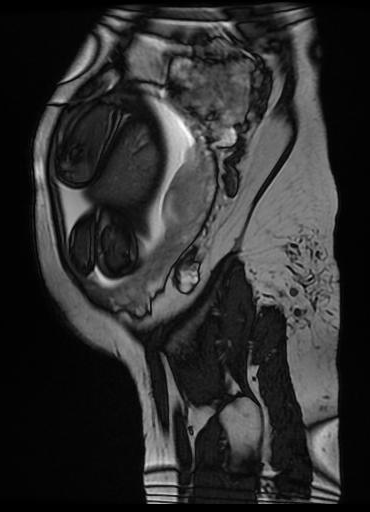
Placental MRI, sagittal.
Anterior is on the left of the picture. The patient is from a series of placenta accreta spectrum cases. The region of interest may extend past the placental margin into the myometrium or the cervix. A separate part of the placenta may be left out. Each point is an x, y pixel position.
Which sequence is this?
Balanced turbo field echo.
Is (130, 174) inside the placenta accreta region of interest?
No, it lies outside the region.
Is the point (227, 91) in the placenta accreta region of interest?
No.
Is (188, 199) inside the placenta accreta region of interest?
Yes.